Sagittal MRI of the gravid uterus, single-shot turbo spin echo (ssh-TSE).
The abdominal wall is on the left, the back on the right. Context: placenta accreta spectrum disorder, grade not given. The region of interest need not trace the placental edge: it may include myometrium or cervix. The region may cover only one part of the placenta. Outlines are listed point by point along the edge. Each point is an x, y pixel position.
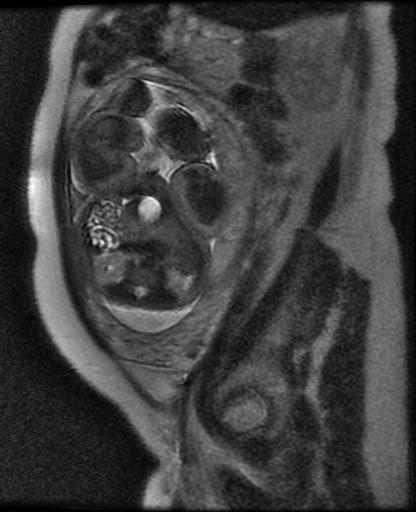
The placental region of interest takes up about 3% of the picture's area.
Position of the placental region of interest: outline (145, 66) (167, 69) (220, 101) (247, 134) (259, 193) (249, 248) (222, 292) (205, 294) (230, 212) (217, 142) (205, 113) (182, 89) (139, 75).